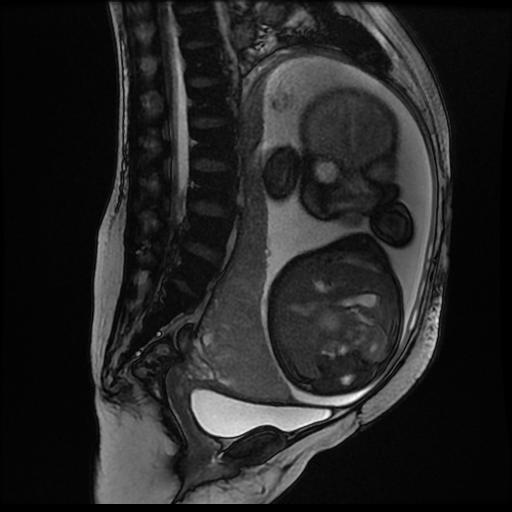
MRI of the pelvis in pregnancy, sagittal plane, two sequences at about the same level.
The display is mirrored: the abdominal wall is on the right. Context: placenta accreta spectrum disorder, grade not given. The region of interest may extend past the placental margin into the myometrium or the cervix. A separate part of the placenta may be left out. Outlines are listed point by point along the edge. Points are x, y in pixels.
Image 1, balanced steady-state free precession: region of interest for placenta accreta, outline 258,79 243,107 244,190 240,233 220,283 187,345 184,358 174,365 167,378 169,396 183,389 201,387 249,400 293,402 278,377 258,315 266,256 264,196 258,164 261,117 261,84.
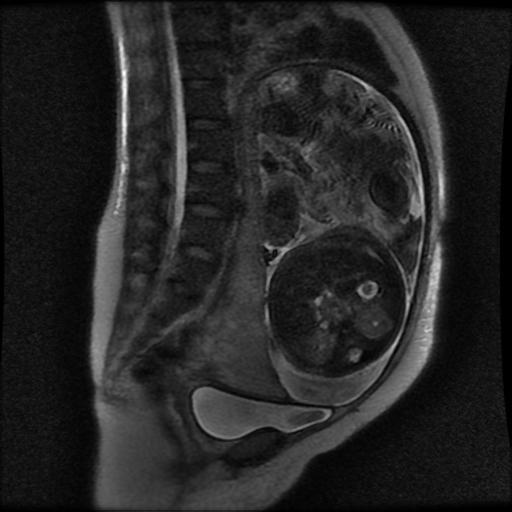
Image 2, single-shot turbo spin echo: region of interest, outline 251,88 241,102 238,123 243,207 215,304 202,320 185,371 188,377 234,392 289,398 268,363 262,339 263,273.